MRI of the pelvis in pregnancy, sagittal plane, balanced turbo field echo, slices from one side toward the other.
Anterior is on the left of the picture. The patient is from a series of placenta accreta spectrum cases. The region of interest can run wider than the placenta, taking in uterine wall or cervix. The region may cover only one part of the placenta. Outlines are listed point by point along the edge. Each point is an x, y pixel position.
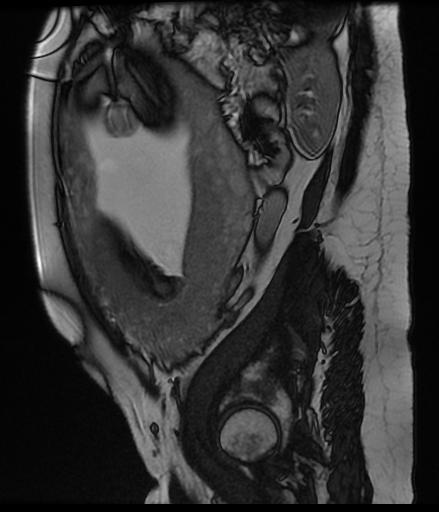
Image 1: region of interest for placenta accreta, outline 168,55 203,80 221,107 257,207 218,322 200,348 172,369 149,363 108,317 82,274 71,226 92,212 107,250 146,299 162,306 187,287 185,252 194,216 191,118.
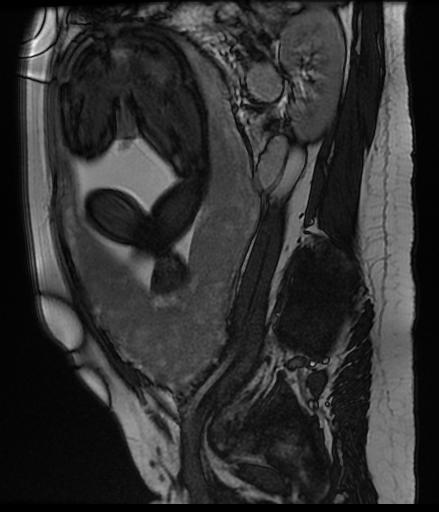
Image 2: region of interest, outline 185,37 226,87 262,207 242,259 227,339 196,383 177,392 144,379 108,337 69,260 62,214 120,263 148,305 166,308 183,300 213,173 210,114.
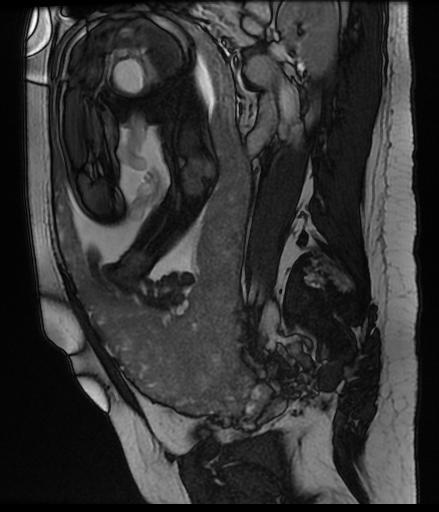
Image 3: region of interest, outline 215,107 224,115 235,112 250,171 238,278 241,346 268,391 253,429 165,406 124,374 87,321 55,224 62,184 76,255 97,289 138,310 165,314 171,323 189,314 206,210 222,169 211,125.
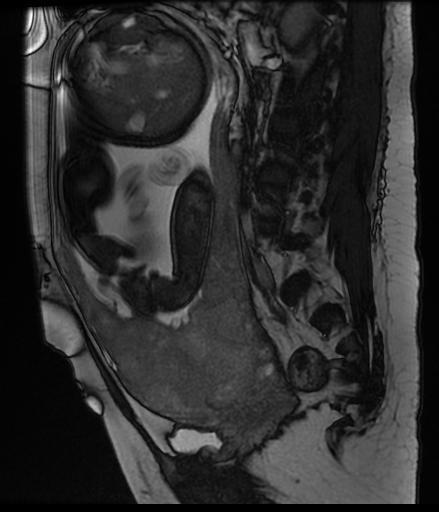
Image 4: region of interest, outline 224,106 252,304 297,400 259,447 246,450 214,432 174,423 128,392 103,356 54,253 73,259 90,296 119,321 183,325 204,292 213,255 217,203 210,132.
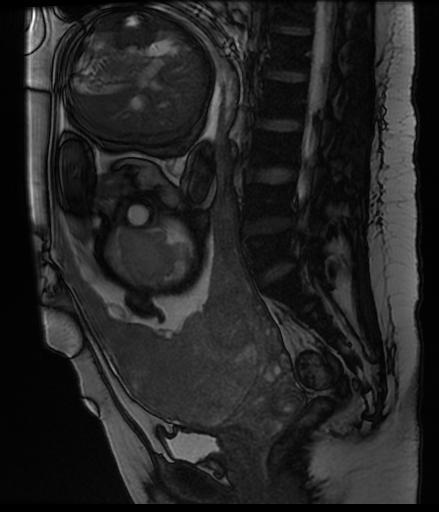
Image 5: region of interest, outline 222,137 234,142 241,254 275,323 302,394 286,423 268,438 254,440 175,422 147,409 127,392 52,252 56,240 63,239 83,282 109,317 149,328 168,340 181,338 185,323 205,313 215,275 217,147.
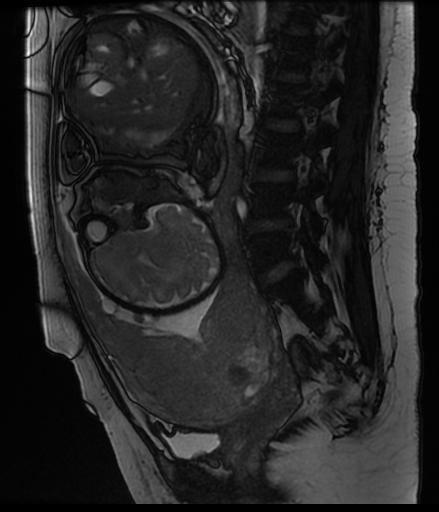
Image 6: region of interest, outline 236,134 242,151 234,206 239,243 256,289 275,314 300,398 275,427 226,434 174,424 129,397 88,326 56,238 59,223 101,313 147,339 179,335 202,344 203,322 228,267 215,214.
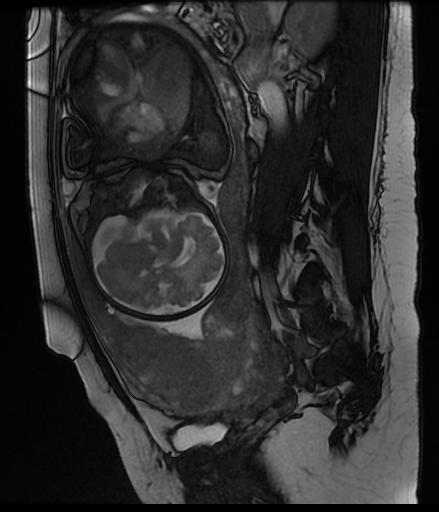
Image 7: region of interest, outline 238,133 250,195 245,221 251,288 284,350 285,387 282,398 253,418 172,417 126,388 97,336 71,268 62,214 97,296 121,323 136,332 201,342 204,316 228,288 234,260 219,196 235,164.
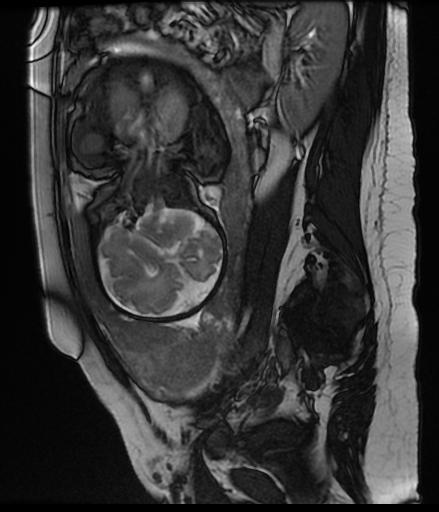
Image 8: region of interest, outline 173,39 220,78 242,112 249,206 232,336 217,378 199,394 168,402 142,391 107,347 78,283 68,232 77,219 100,296 120,316 129,322 199,333 207,309 229,275 231,244 222,216 222,184 232,165 234,146 207,86 184,62.
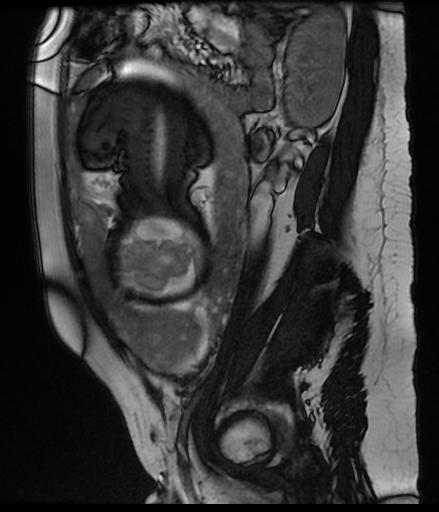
Image 9: region of interest, outline 181,66 224,89 237,115 245,148 246,245 227,324 217,345 192,372 165,374 152,369 123,344 106,320 77,248 72,197 95,205 106,237 109,288 123,305 160,314 188,310 211,288 213,184 218,159 209,117 203,114.